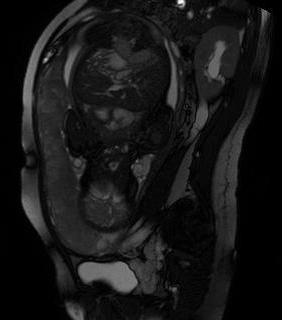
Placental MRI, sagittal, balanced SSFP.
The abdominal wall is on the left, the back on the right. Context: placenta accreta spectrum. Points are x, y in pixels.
Maternal bowel: (182, 25).
Fetal trunk: (136, 67).
Fetal limb: (84, 142).
Fetal face or neck: (93, 171).
Iliopsoas muscle: (162, 176).
Placenta: (66, 185) and (103, 241).
Maternal bladder: (90, 271) and (120, 275).